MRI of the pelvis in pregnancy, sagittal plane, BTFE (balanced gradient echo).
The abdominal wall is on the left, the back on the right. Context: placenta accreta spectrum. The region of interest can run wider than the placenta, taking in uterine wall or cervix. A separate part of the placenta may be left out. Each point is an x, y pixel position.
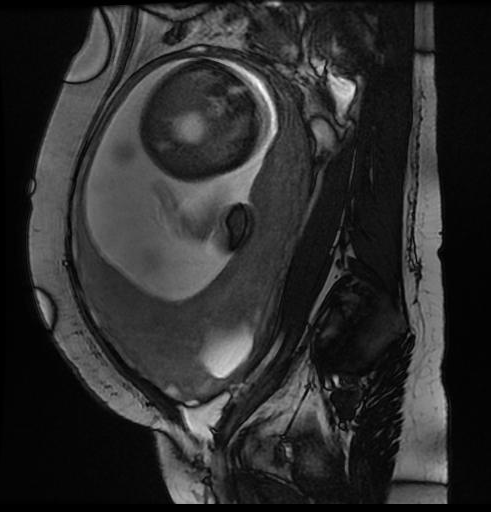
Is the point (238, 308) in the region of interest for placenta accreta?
Yes, it is inside.
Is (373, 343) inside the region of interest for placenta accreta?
No.
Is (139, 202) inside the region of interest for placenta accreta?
No.